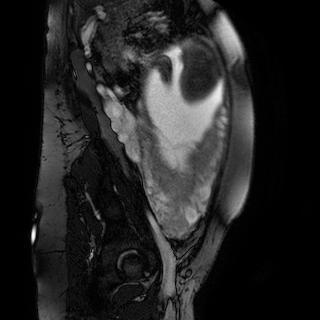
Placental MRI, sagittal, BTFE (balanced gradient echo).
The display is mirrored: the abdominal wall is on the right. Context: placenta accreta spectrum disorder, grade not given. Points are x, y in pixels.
Amniotic fluid: (178, 122).
Subcutaneous fat: (56, 163), (233, 166) and (55, 198).
Placenta: (176, 186).
Hip bone: (109, 257).
Gluteal muscle: (77, 270).